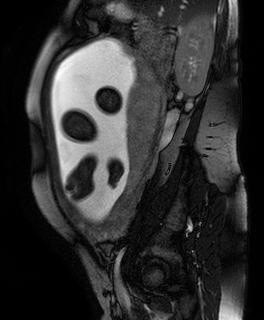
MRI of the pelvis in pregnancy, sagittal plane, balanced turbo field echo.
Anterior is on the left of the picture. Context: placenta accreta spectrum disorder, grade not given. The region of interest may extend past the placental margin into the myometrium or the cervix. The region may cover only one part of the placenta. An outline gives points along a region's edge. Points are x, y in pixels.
Position of the placental region of interest: outline 125,43 135,47 149,61 165,87 163,112 178,109 178,116 170,141 158,152 153,174 143,190 124,236 95,241 83,231 98,225 110,215 113,206 125,191 130,173 128,101 140,70 138,60 127,51.
The region is at most about 20% as thick as it is long.